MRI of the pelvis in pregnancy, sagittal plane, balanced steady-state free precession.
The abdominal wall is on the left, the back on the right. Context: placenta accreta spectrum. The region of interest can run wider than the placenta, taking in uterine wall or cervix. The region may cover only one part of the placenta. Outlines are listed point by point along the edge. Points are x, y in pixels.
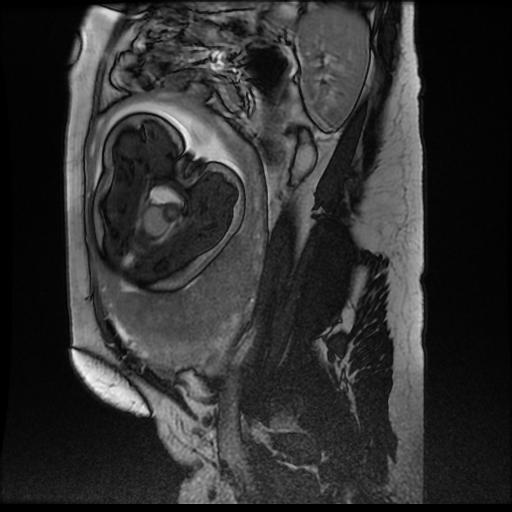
Region of interest for placenta accreta: outline 216,124 246,142 263,161 265,257 260,286 250,316 217,375 195,365 170,377 147,366 124,344 103,293 99,267 126,291 167,294 199,280 228,252 246,209 247,177.
- The region fills about 6% of the picture.